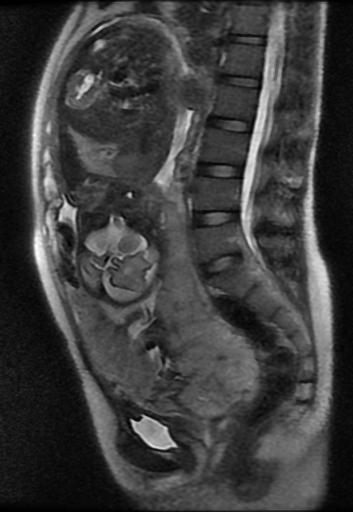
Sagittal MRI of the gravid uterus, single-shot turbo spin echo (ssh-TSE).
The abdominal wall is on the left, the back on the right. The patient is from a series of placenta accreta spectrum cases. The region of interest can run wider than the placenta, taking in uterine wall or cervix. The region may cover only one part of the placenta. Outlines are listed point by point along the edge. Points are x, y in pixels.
- The placenta accreta region of interest spans about 50% of the picture's height.
- It takes up about 11% of the picture's area.
Position of the placenta accreta region of interest: outline 168,189 182,198 193,261 214,306 260,352 253,394 237,425 218,444 193,439 167,417 104,379 71,315 63,280 139,347 156,370 164,370 170,354 162,334 158,299.